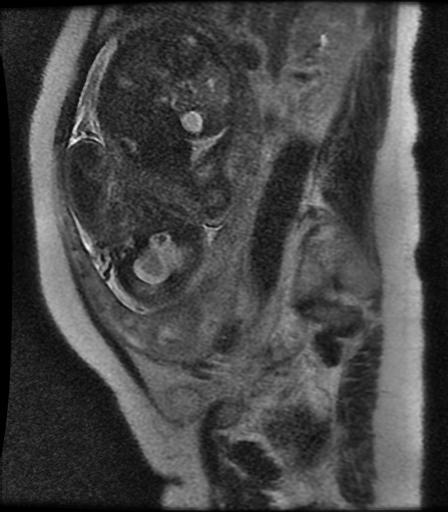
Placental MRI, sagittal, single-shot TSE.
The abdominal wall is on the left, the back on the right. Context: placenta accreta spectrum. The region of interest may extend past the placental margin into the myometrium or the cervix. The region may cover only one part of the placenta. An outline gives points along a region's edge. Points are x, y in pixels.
The region of interest for placenta accreta takes up about 5% of the picture's area. From top to bottom the region covers roughly 30% of the picture.
Region of interest for placenta accreta: outline (246, 204) (253, 209) (231, 318) (212, 346) (195, 361) (167, 361) (132, 351) (82, 287) (66, 212) (108, 291) (133, 311) (150, 316) (183, 300) (194, 289) (212, 257) (217, 232).